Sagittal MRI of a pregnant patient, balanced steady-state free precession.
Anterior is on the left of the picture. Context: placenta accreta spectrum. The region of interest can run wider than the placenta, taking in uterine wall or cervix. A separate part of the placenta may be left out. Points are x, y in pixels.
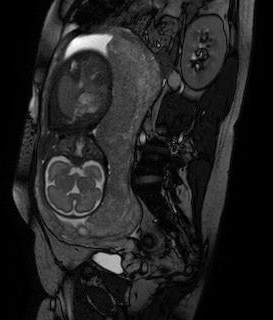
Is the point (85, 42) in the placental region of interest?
No, it lies outside the region.
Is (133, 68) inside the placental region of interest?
Yes.
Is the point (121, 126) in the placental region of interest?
Yes, it lies within the region.